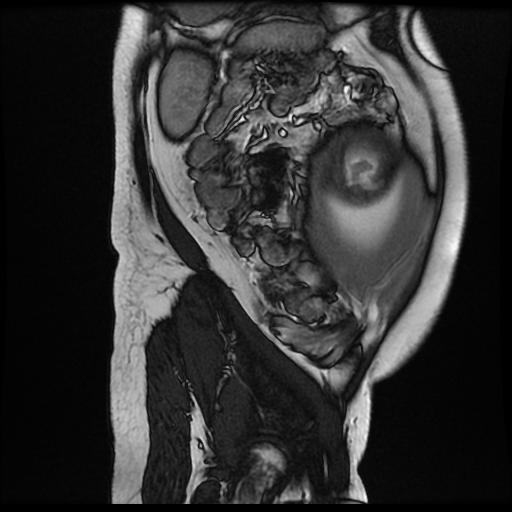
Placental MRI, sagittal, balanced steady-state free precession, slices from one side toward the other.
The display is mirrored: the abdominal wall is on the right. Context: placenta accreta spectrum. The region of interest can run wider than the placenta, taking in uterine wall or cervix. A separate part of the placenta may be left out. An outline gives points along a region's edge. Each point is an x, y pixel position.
Image 1: placental region of interest, outline (413, 160) (408, 164) (394, 230) (382, 247) (372, 250) (353, 249) (346, 241) (311, 173) (309, 176) (308, 215) (302, 233) (354, 299) (386, 306) (403, 293) (414, 270) (434, 220) (434, 201).
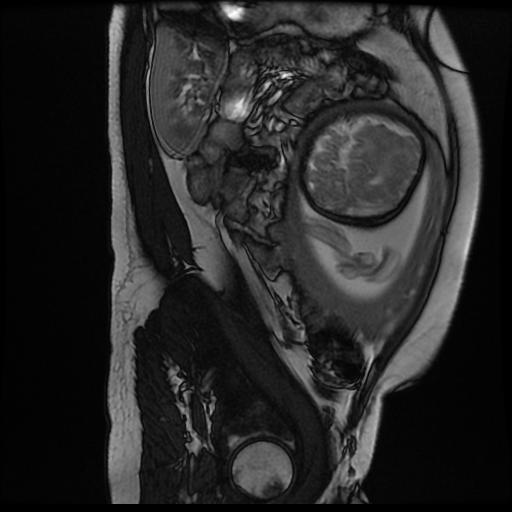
Image 2: region of interest, outline (428, 135) (426, 136) (432, 162) (432, 194) (416, 245) (403, 280) (374, 298) (355, 299) (337, 290) (312, 258) (297, 221) (292, 186) (289, 199) (289, 244) (291, 266) (295, 274) (309, 299) (323, 314) (344, 325) (358, 325) (369, 335) (382, 336) (408, 312) (422, 283) (438, 236) (446, 204) (447, 177) (435, 137).
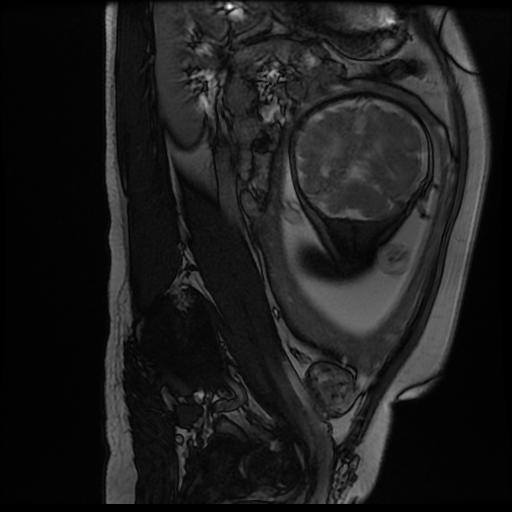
Image 3: region of interest, outline (441, 140) (443, 178) (439, 206) (423, 260) (398, 310) (376, 333) (361, 338) (352, 338) (337, 330) (311, 310) (300, 298) (283, 262) (278, 215) (279, 143) (269, 171) (267, 200) (259, 222) (259, 243) (269, 283) (292, 334) (305, 343) (331, 349) (353, 370) (360, 372) (384, 358) (410, 316) (432, 269) (456, 186) (452, 156).
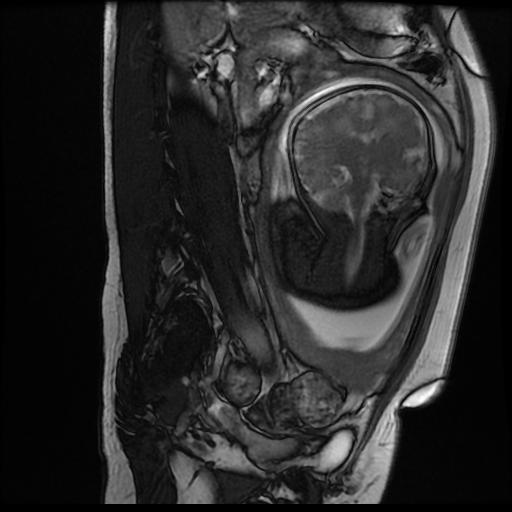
Image 4: region of interest, outline (447, 172) (436, 197) (432, 243) (404, 318) (392, 338) (366, 353) (320, 347) (296, 318) (278, 282) (269, 249) (266, 185) (261, 193) (257, 208) (259, 249) (268, 297) (282, 342) (306, 365) (349, 391) (372, 391) (384, 382) (404, 345) (425, 294) (455, 196) (455, 179).
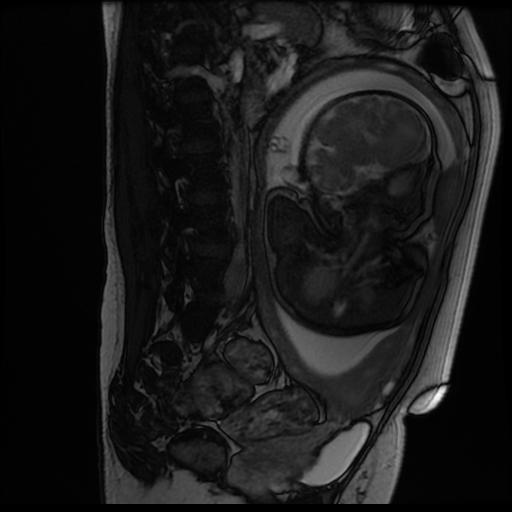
Image 5: region of interest, outline (467, 162) (458, 163) (442, 173) (435, 209) (438, 224) (436, 249) (428, 276) (404, 325) (355, 373) (326, 377) (306, 374) (309, 383) (324, 400) (328, 416) (336, 421) (351, 422) (384, 406) (404, 372) (433, 301) (446, 246) (445, 235) (460, 200).
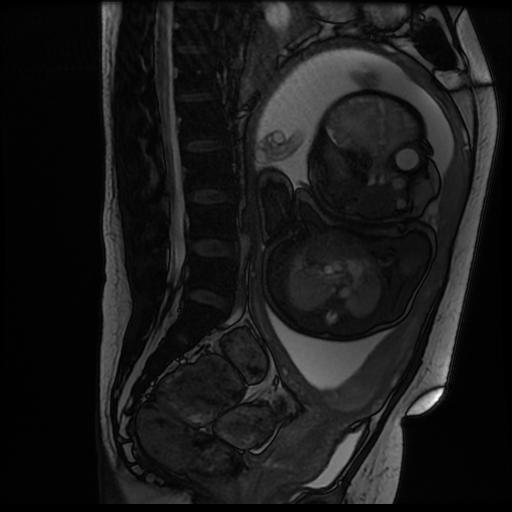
Image 6: region of interest, outline (401, 54) (403, 67) (439, 100) (456, 141) (456, 153) (442, 202) (440, 246) (434, 270) (422, 286) (409, 318) (375, 350) (345, 386) (334, 390) (311, 390) (298, 385) (303, 400) (299, 412) (285, 423) (262, 454) (265, 461) (277, 470) (315, 472) (323, 466) (349, 427) (383, 406) (404, 372) (420, 325) (443, 280) (468, 187) (470, 152) (460, 118) (446, 92) (414, 59).
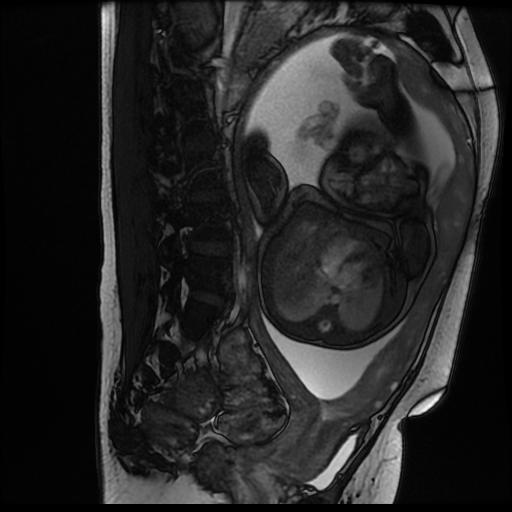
Image 7: region of interest, outline (391, 35) (385, 37) (398, 55) (407, 88) (441, 115) (455, 147) (456, 175) (441, 205) (436, 261) (410, 320) (368, 368) (357, 386) (334, 402) (319, 401) (296, 380) (275, 349) (254, 304) (251, 326) (289, 396) (286, 423) (265, 457) (266, 466) (276, 469) (319, 471) (349, 431) (366, 421) (397, 389) (423, 338) (465, 237) (475, 170) (467, 121) (452, 93) (436, 82) (430, 69) (412, 49).
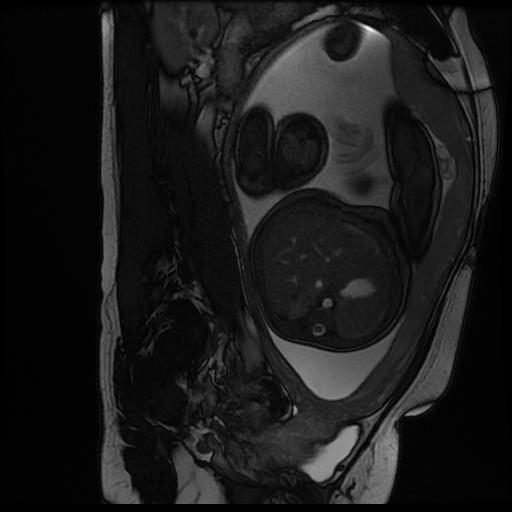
Image 8: region of interest, outline (400, 33) (396, 37) (395, 55) (397, 88) (412, 110) (449, 150) (458, 169) (456, 179) (435, 241) (416, 272) (409, 311) (401, 331) (387, 358) (358, 391) (334, 402) (321, 401) (305, 388) (281, 356) (265, 345) (275, 375) (297, 407) (287, 421) (288, 432) (296, 442) (312, 444) (321, 441) (346, 422) (369, 415) (390, 398) (426, 331) (464, 240) (475, 183) (466, 119) (452, 94) (436, 81) (422, 56).
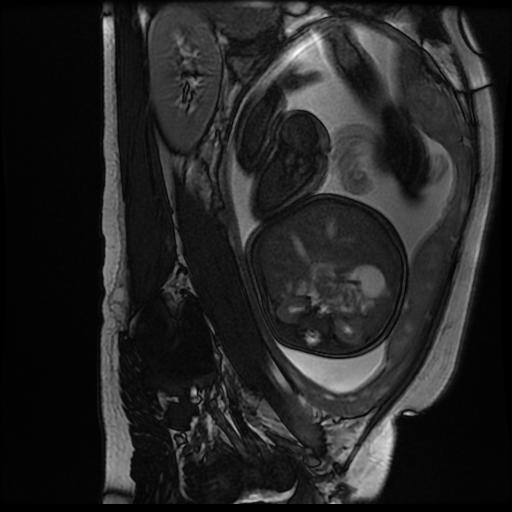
Image 9: region of interest, outline (414, 42) (403, 45) (403, 89) (408, 115) (419, 129) (452, 151) (456, 180) (454, 196) (441, 222) (423, 239) (415, 256) (408, 306) (396, 330) (387, 364) (360, 391) (334, 394) (309, 382) (277, 347) (296, 390) (321, 410) (343, 416) (372, 409) (416, 361) (463, 231) (472, 191) (474, 152) (470, 130) (453, 91) (429, 79) (421, 50).
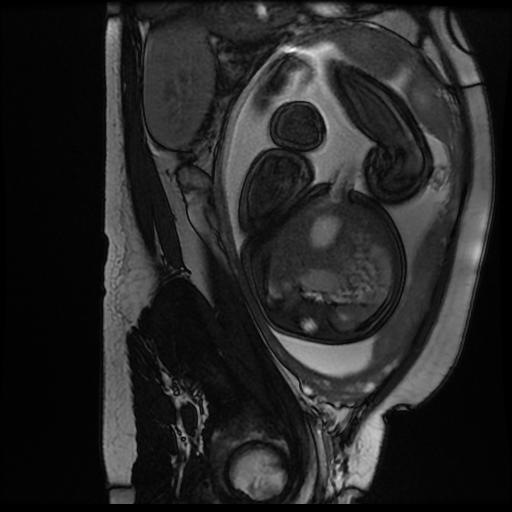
Image 10: region of interest, outline (355, 21) (331, 35) (337, 46) (361, 67) (387, 79) (400, 60) (407, 64) (414, 113) (449, 150) (452, 185) (416, 260) (406, 295) (375, 339) (363, 370) (347, 378) (331, 378) (303, 369) (304, 393) (337, 407) (373, 395) (397, 370) (413, 344) (445, 265) (460, 208) (462, 179) (459, 116) (449, 90) (405, 39) (389, 29).
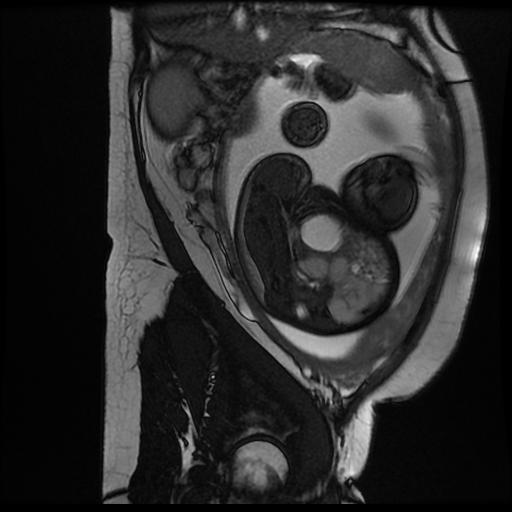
Image 11: region of interest, outline (336, 27) (311, 30) (297, 37) (286, 48) (286, 54) (316, 52) (367, 88) (409, 89) (423, 105) (441, 201) (441, 217) (434, 239) (398, 310) (382, 314) (374, 321) (350, 353) (323, 365) (336, 394) (344, 397) (379, 369) (402, 341) (425, 302) (445, 241) (457, 180) (457, 155) (455, 123) (430, 81) (382, 38).
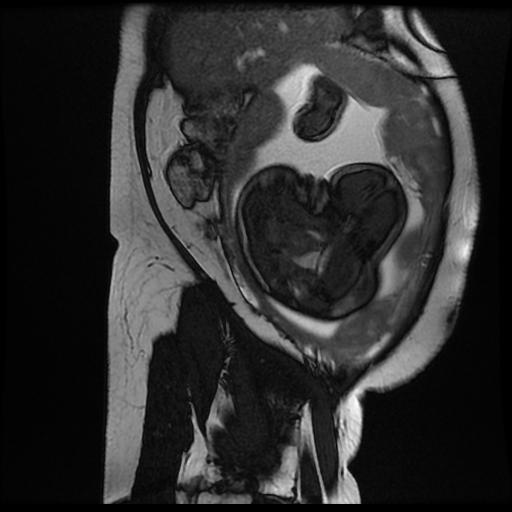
Image 12: region of interest, outline (343, 43) (320, 48) (306, 62) (315, 62) (370, 105) (390, 108) (385, 148) (408, 157) (412, 176) (425, 190) (424, 234) (418, 230) (408, 235) (398, 253) (401, 265) (413, 263) (400, 293) (345, 320) (331, 342) (338, 366) (358, 368) (380, 354) (404, 320) (433, 256) (446, 196) (446, 142) (434, 101) (421, 88) (361, 48).